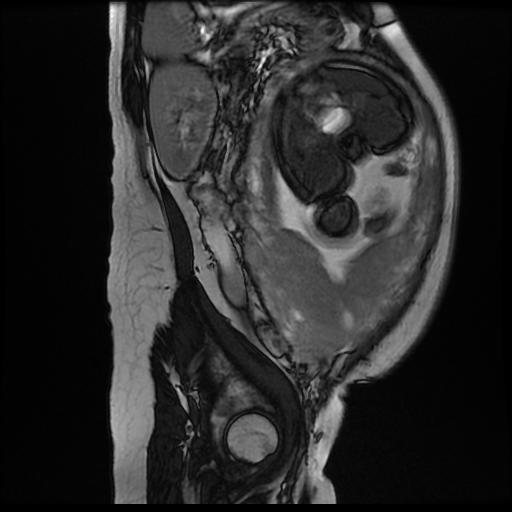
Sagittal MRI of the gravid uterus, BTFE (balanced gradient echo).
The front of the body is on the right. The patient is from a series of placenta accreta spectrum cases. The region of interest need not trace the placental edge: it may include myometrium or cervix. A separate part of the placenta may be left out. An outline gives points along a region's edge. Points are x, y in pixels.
The placental region of interest spans about 50% of the picture's height.
{"placental region of interest": "outline (262, 115) (238, 162) (235, 178) (241, 195) (233, 210) (245, 231) (244, 258) (268, 318) (279, 330) (292, 360) (310, 366) (309, 375) (375, 332) (400, 304) (422, 264) (437, 221) (438, 171) (433, 163) (423, 164) (409, 227) (357, 258) (343, 284) (348, 313) (356, 316) (356, 328) (346, 330) (339, 286) (328, 281) (321, 257) (275, 224) (273, 165) (265, 149)"}